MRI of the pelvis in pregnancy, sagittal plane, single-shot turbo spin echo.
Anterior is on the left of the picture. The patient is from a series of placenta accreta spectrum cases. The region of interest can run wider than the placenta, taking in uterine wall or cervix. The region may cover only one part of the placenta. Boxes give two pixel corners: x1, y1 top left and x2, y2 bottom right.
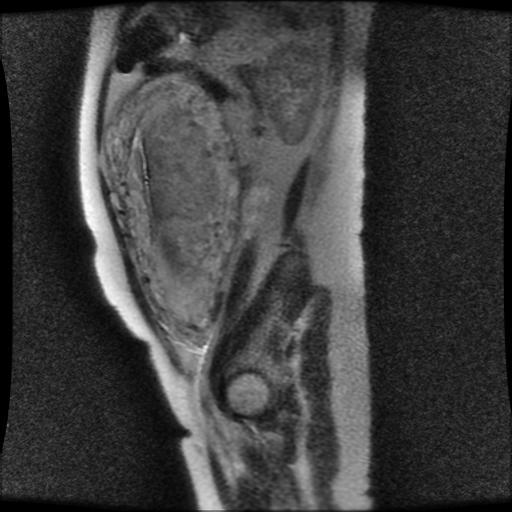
Measurements: The region of interest for placenta accreta is at most about 35% as thick as it is long. It takes up about 9% of the picture's area.
Position of the region of interest for placenta accreta: box x1=100 y1=76 x2=238 y2=345.